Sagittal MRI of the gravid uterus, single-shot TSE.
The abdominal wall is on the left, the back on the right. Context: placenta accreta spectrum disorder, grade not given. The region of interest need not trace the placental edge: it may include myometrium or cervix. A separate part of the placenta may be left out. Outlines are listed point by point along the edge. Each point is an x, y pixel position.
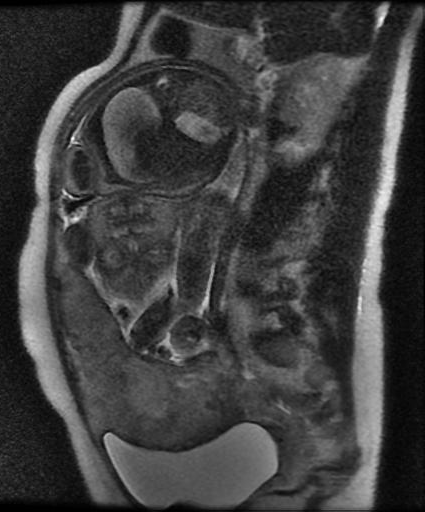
Region of interest for placenta accreta: outline 60,265 88,281 138,355 170,365 203,354 228,358 241,375 246,417 189,448 153,447 113,430 77,387 55,318.
Measurements: The region takes up about 8% of the picture's area. It is at most about 35% as thick as it is long.